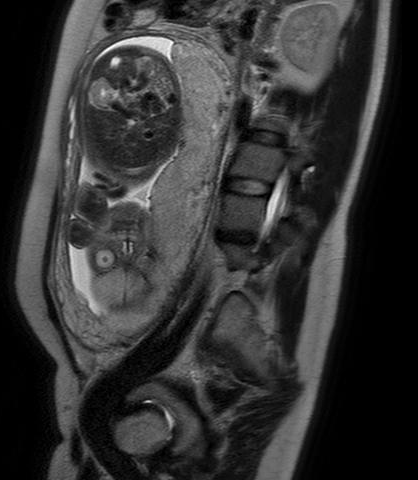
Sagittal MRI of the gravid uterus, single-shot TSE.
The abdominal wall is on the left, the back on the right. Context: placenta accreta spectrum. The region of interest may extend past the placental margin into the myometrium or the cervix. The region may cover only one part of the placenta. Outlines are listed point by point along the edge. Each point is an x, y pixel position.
{"placental region of interest": "outline 179,31 203,40 222,58 234,86 215,185 185,275 163,313 143,332 126,336 104,323 134,313 153,291 160,238 152,193 182,148 186,123 186,91 173,53"}
The region spans about 65% of the picture's height. It takes up about 6% of the picture's area.